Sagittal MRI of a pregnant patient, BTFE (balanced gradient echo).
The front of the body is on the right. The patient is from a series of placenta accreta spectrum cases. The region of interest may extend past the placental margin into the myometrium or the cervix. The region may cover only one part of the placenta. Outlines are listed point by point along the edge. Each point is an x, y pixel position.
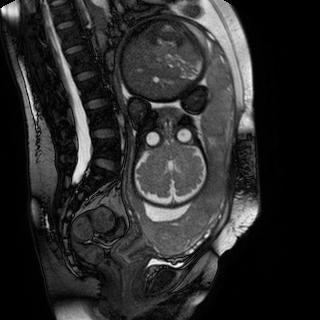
From top to bottom the placental region of interest covers roughly 70% of the picture.
Position of the placental region of interest: outline 215,41 208,75 213,93 202,124 210,157 207,181 187,212 167,223 149,220 125,184 123,194 130,221 112,247 114,256 127,265 142,263 151,256 189,254 208,239 223,217 232,152 234,91 225,56.